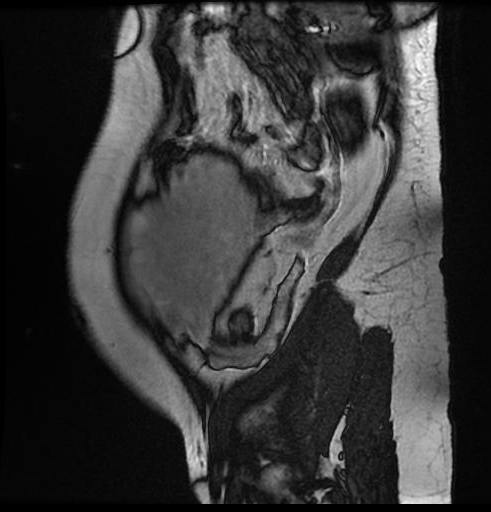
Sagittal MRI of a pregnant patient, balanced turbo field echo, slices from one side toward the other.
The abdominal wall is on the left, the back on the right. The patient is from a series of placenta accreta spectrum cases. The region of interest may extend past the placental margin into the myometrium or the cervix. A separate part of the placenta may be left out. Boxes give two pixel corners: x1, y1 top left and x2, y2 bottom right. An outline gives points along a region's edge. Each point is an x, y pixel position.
Image 1: placental region of interest, box x1=127 y1=159 x2=259 y2=337.
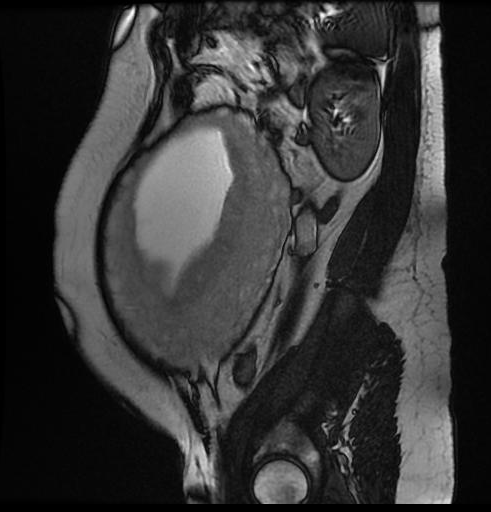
Image 2: region of interest, outline 210,107 244,111 262,130 289,187 287,228 272,277 231,347 207,362 165,363 122,323 106,287 111,205 126,173 160,141 134,194 134,239 127,246 168,260 167,289 176,298 188,271 212,245 233,170 223,137 213,129 165,137 192,111.
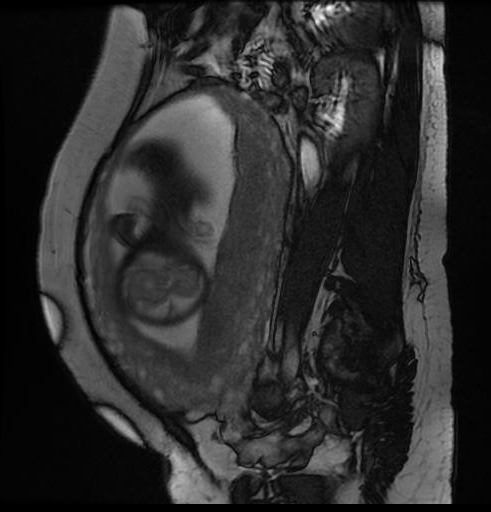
Image 3: region of interest, outline 225,85 254,97 271,114 293,181 283,214 264,358 240,420 221,422 215,414 184,418 151,394 114,355 88,307 83,251 89,227 102,223 108,274 123,320 166,353 194,352 218,275 226,217 239,182 236,125 223,97.
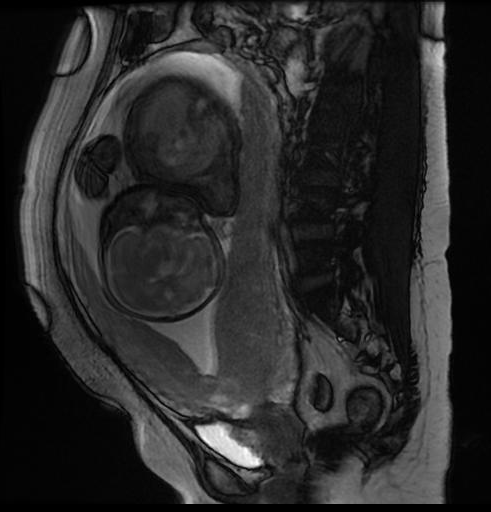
Image 4: region of interest, outline 253,64 280,96 276,249 297,333 298,419 305,427 300,458 278,463 247,452 221,423 181,415 154,394 99,331 75,293 72,271 73,241 114,310 152,324 191,370 216,375 214,317 243,197 245,82.
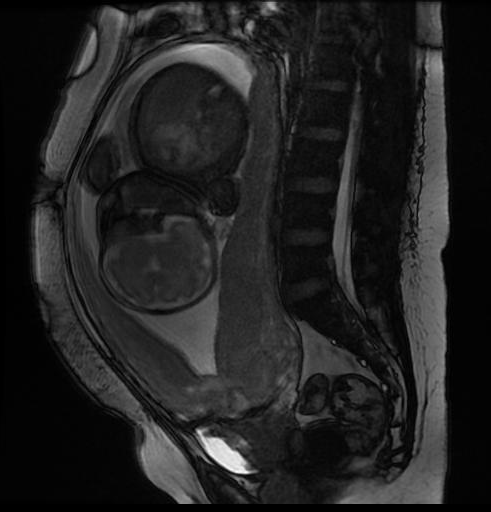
Image 5: region of interest, outline 272,59 279,77 279,278 299,334 301,371 286,450 271,463 249,467 203,423 171,417 108,352 69,264 65,217 77,183 101,286 191,368 212,374 223,297 220,255 237,221 252,156 254,86.
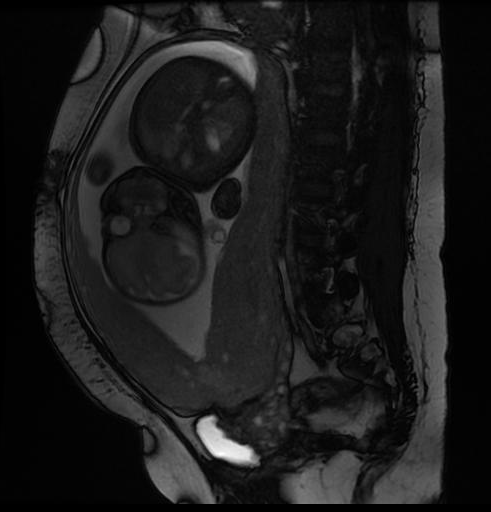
Image 6: region of interest, outline 261,50 277,55 289,114 291,153 281,185 277,260 291,336 288,396 294,415 278,447 263,451 224,435 216,413 178,413 148,390 92,326 63,250 72,197 84,250 106,283 193,363 211,358 221,256 253,191.
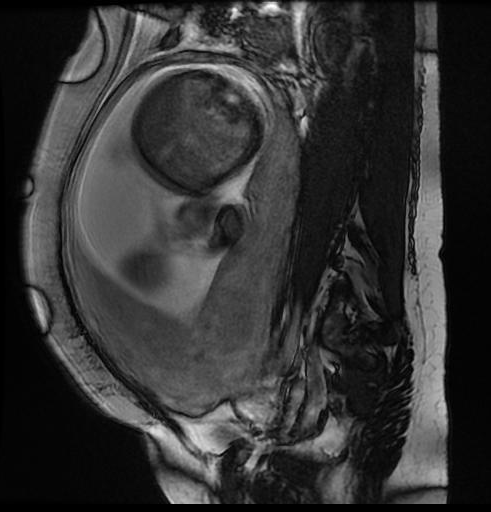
Image 7: region of interest, outline 284,102 297,167 282,276 265,333 267,378 206,413 174,413 126,380 95,341 76,290 72,216 82,249 128,295 173,316 196,317 224,258 249,227 246,190.
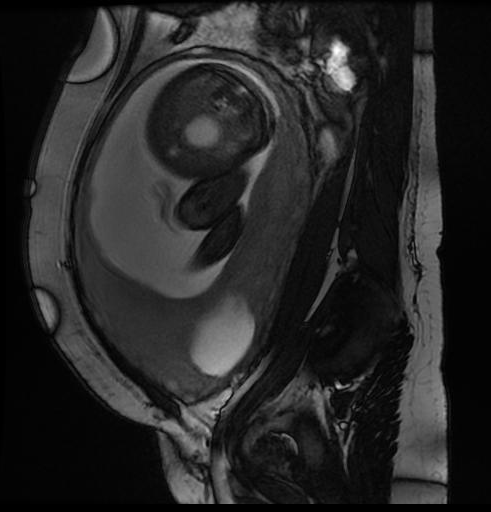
Image 8: region of interest, outline 286,112 298,117 306,149 308,186 301,231 252,361 225,387 202,398 183,400 154,383 120,351 97,318 78,271 73,236 79,189 95,244 117,273 163,297 198,298 219,292 218,304 195,325 189,355 206,375 225,377 249,349 252,315 242,294 219,287 219,274 241,242 252,191 277,143 279,120.
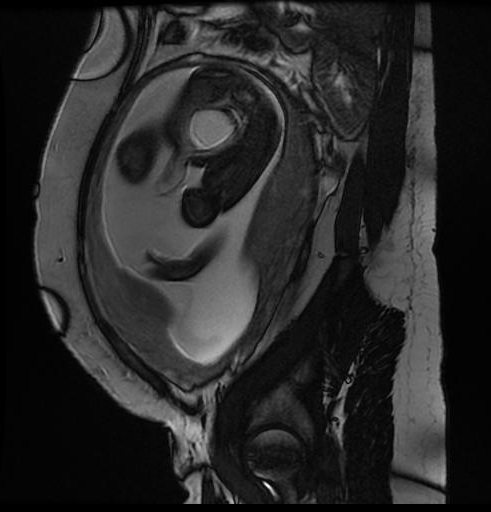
Image 9: region of interest, outline 302,110 312,136 315,188 308,233 289,283 267,330 245,361 181,390 130,351 94,293 85,254 85,218 92,190 95,188 111,260 156,287 168,310 174,345 188,361 215,363 251,323 259,284 256,265 246,250 248,235 285,151 292,117.
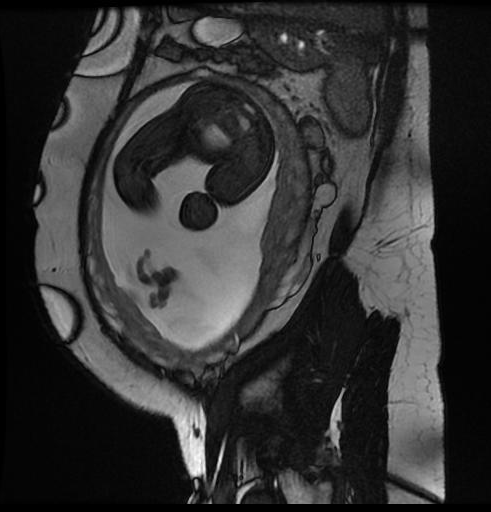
Image 10: region of interest, outline 234,77 250,80 272,93 294,119 306,164 307,212 266,313 227,356 190,371 152,359 111,322 95,288 85,249 86,208 101,153 123,119 112,138 100,187 101,259 121,293 169,344 202,348 228,334 246,308 260,272 266,219 279,176 278,129 273,116 253,91 230,79.
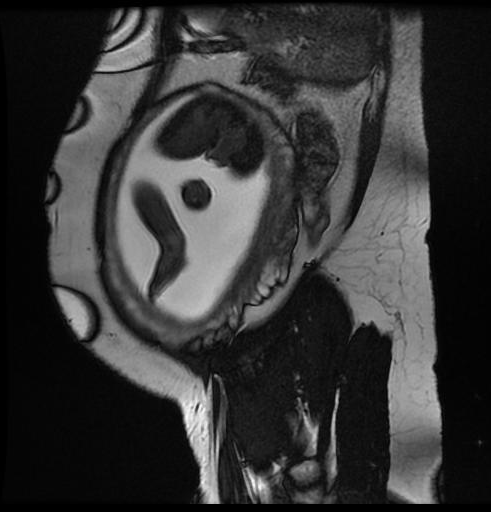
Image 11: region of interest, outline 275,121 288,140 294,189 282,247 250,304 224,330 203,339 160,341 137,329 111,282 104,213 111,166 125,141 148,123 123,166 115,219 118,266 130,287 149,303 184,320 199,320 212,309 249,244 269,184.
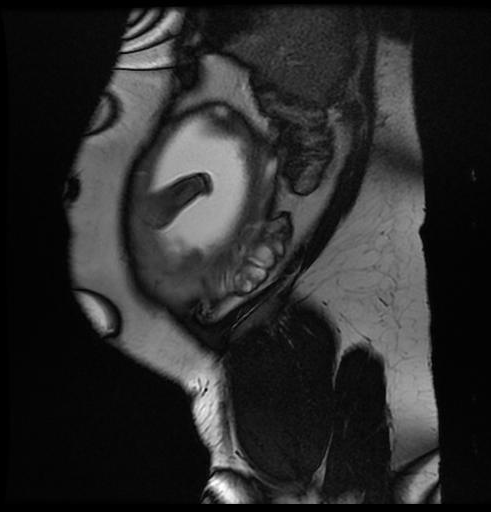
Image 12: region of interest, outline 183,116 159,154 151,177 149,233 157,250 185,252 199,247 206,255 234,232 247,204 249,134 260,130 277,160 271,203 257,247 209,301 172,301 155,293 133,271 129,213 135,168 150,141 166,124.